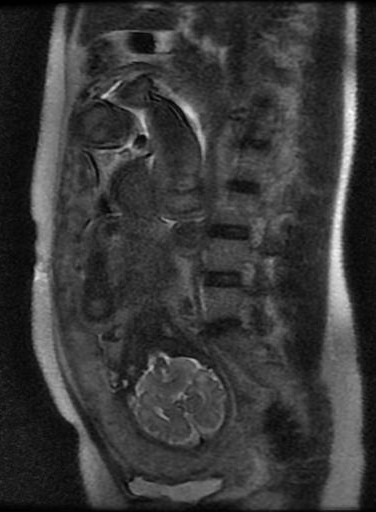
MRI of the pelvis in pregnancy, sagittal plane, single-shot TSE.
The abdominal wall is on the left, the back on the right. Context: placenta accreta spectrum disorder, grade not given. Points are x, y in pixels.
Position of the maternal bowel: (141, 40) and (209, 76).
Position of the fetal limb: (119, 122).
Position of the fetal trunk: (146, 288).